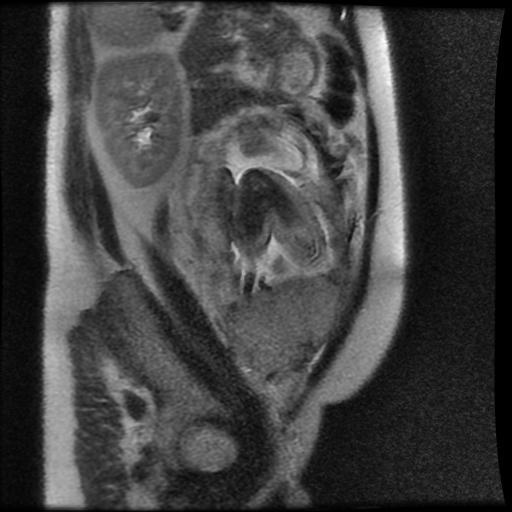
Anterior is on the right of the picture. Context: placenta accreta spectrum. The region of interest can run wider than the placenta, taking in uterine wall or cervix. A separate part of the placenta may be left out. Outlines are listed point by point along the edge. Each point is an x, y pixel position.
Placental MRI, sagittal, single-shot TSE.
The placental region of interest fills about 5% of the picture.
Position of the placental region of interest: outline 222,144 190,153 186,191 202,285 209,313 242,371 278,378 305,362 328,326 335,298 325,279 274,285 257,295 236,293 218,202.